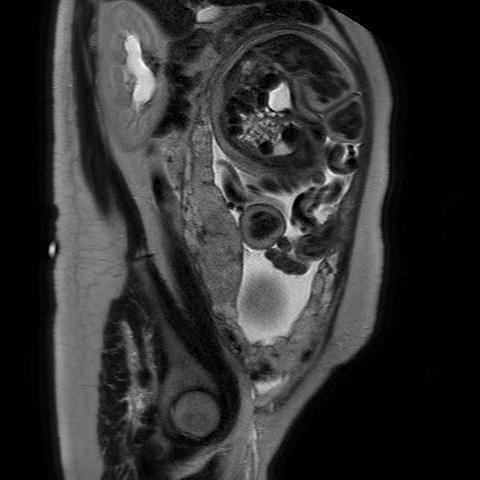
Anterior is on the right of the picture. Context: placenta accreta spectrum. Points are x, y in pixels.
Sagittal MRI of a pregnant patient, single-shot TSE.
Maternal kidney: (144, 86) and (113, 127).
Fetal trunk: (278, 98).
Placenta: (204, 234).
Myometrium: (286, 349).
Subcutaneous fat: (83, 351).
Gluteal muscle: (115, 383).
Femoral head: (203, 413).